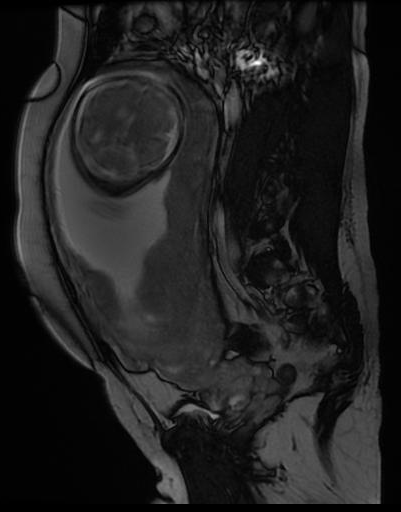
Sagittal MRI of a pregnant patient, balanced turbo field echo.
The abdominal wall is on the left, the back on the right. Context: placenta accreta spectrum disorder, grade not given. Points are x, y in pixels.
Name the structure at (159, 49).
Maternal bowel.
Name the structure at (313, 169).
Paraspinal muscle.
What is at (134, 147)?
Fetal brain.
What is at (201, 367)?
Placenta.
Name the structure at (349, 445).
Gluteal muscle.